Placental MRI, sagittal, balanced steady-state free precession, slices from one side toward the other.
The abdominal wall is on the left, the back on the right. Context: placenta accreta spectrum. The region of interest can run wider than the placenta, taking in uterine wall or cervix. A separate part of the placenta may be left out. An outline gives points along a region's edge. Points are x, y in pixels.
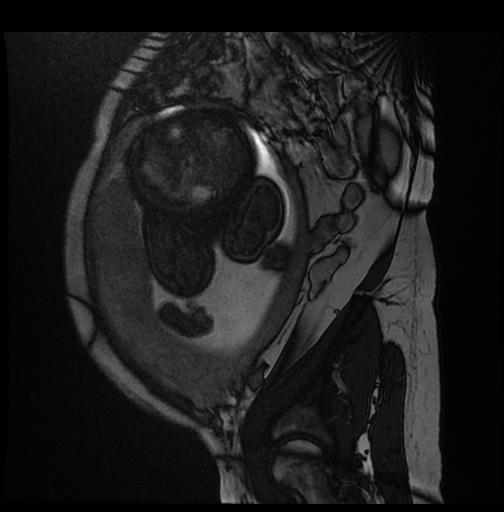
Image 1: placental region of interest, outline (118, 175) (137, 220) (151, 312) (161, 327) (180, 345) (253, 358) (240, 387) (222, 402) (198, 407) (172, 393) (111, 335) (93, 272) (92, 218) (103, 185).
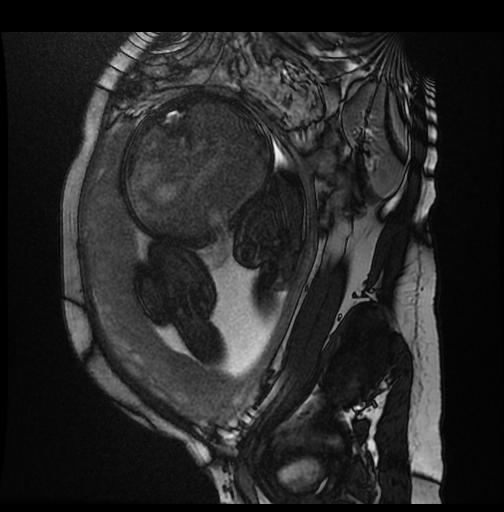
Image 2: region of interest, outline (129, 119) (114, 175) (130, 222) (136, 295) (171, 349) (226, 377) (242, 376) (258, 366) (252, 402) (241, 420) (195, 420) (162, 401) (127, 366) (103, 329) (88, 281) (81, 214) (91, 173) (108, 136).
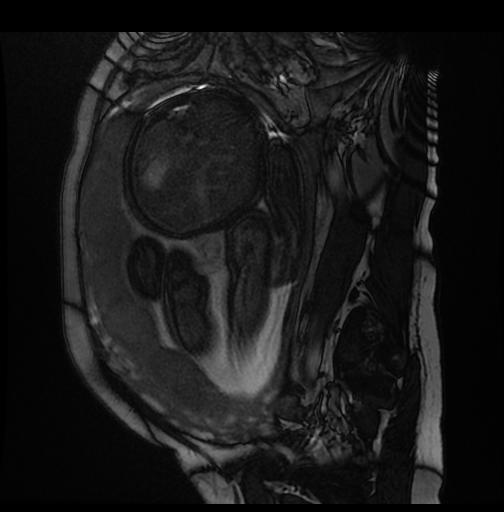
Image 3: region of interest, outline (119, 115) (138, 115) (122, 142) (119, 169) (119, 205) (130, 224) (123, 277) (154, 309) (158, 345) (234, 396) (260, 394) (282, 376) (270, 400) (271, 432) (246, 445) (222, 446) (175, 426) (97, 347) (77, 241) (81, 186) (96, 130).
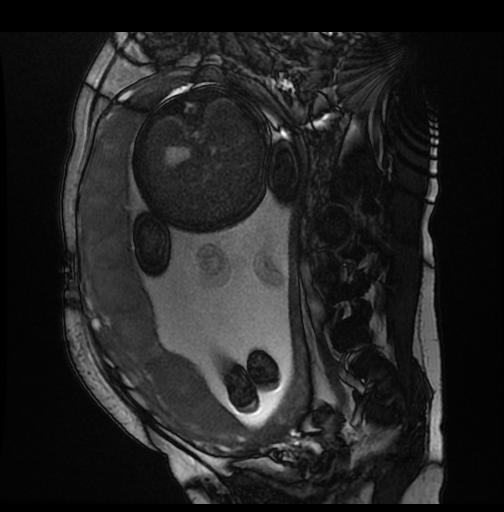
Image 4: region of interest, outline (117, 112) (136, 113) (126, 166) (127, 226) (158, 341) (199, 372) (227, 414) (280, 437) (275, 444) (213, 455) (173, 435) (111, 370) (86, 321) (75, 212) (94, 127).
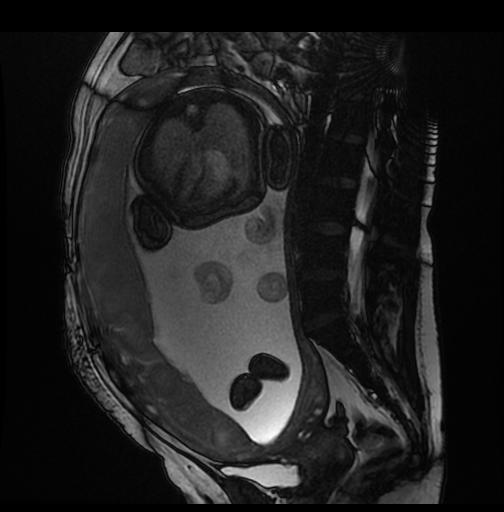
Image 5: region of interest, outline (124, 117) (142, 118) (124, 162) (124, 226) (153, 339) (177, 376) (251, 443) (284, 445) (317, 425) (337, 436) (352, 458) (332, 473) (304, 473) (296, 463) (229, 465) (204, 458) (145, 411) (142, 387) (87, 299) (77, 264) (77, 212) (98, 126).
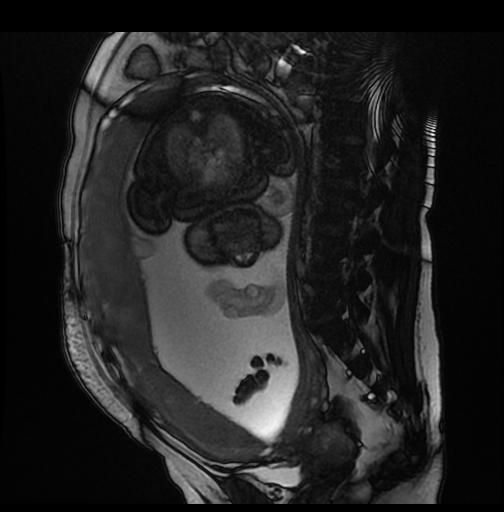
Image 6: region of interest, outline (106, 115) (144, 121) (148, 129) (128, 163) (121, 213) (137, 254) (159, 365) (272, 450) (256, 460) (223, 462) (195, 454) (156, 421) (153, 405) (101, 357) (87, 314) (79, 252) (81, 190) (93, 160) (97, 130).
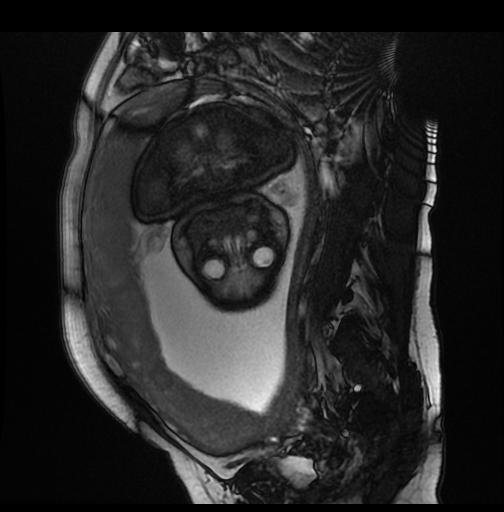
Image 7: region of interest, outline (102, 135) (142, 137) (134, 175) (134, 251) (161, 358) (182, 382) (211, 399) (269, 418) (253, 443) (206, 452) (173, 433) (92, 332) (82, 213).
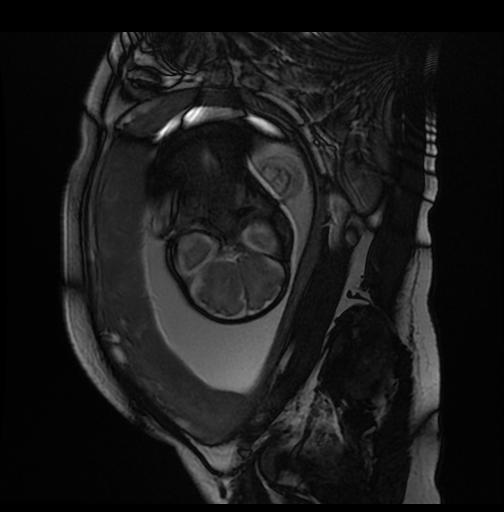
Image 8: region of interest, outline (116, 144) (145, 147) (140, 251) (157, 333) (198, 381) (254, 403) (244, 426) (223, 444) (206, 443) (153, 399) (120, 359) (99, 317) (88, 194) (100, 160).
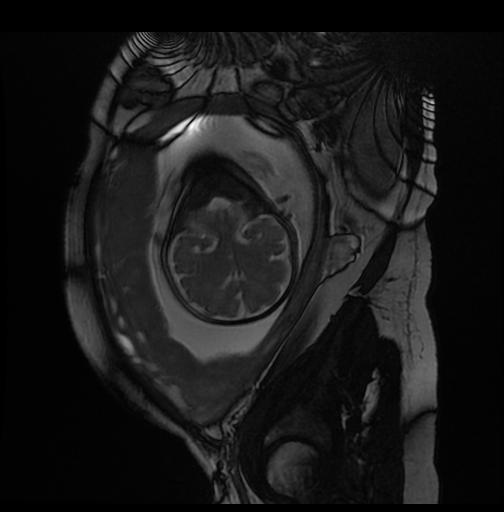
Image 9: region of interest, outline (141, 154) (155, 154) (157, 167) (158, 204) (148, 233) (147, 283) (166, 323) (166, 335) (205, 366) (221, 359) (267, 359) (216, 422) (192, 425) (131, 365) (107, 316) (95, 276) (94, 231) (104, 175) (111, 158).
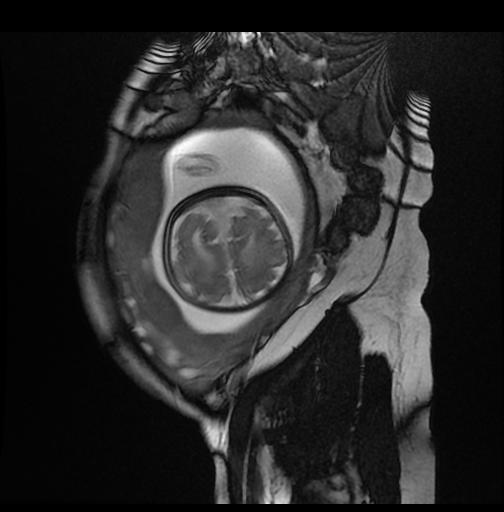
Image 10: region of interest, outline (152, 154) (161, 157) (162, 194) (159, 219) (147, 251) (150, 270) (191, 324) (234, 333) (213, 364) (193, 382) (172, 373) (138, 345) (115, 303) (108, 262) (108, 210) (118, 175) (132, 156).
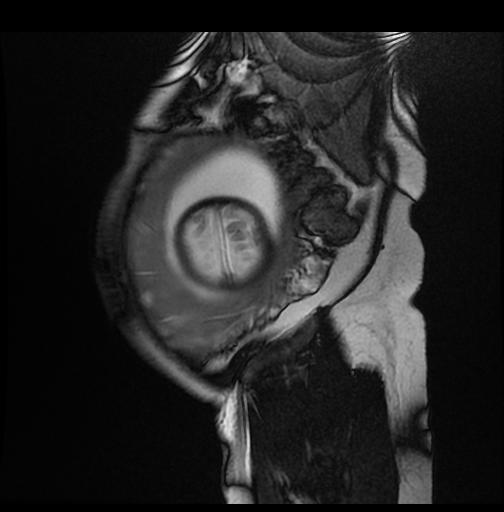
Image 11: region of interest, outline (206, 134) (223, 148) (196, 165) (166, 205) (176, 274) (204, 301) (273, 284) (261, 310) (223, 343) (177, 352) (143, 312) (125, 236) (142, 183) (177, 144).